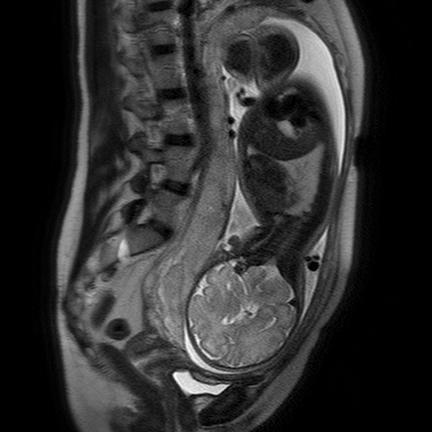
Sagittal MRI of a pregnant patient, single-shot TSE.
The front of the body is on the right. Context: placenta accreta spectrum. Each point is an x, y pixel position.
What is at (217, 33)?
Placenta.
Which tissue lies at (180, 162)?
Maternal vertebral body.
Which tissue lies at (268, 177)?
Fetal trunk.
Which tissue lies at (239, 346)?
Fetal brain.
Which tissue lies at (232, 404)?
Pubic bone.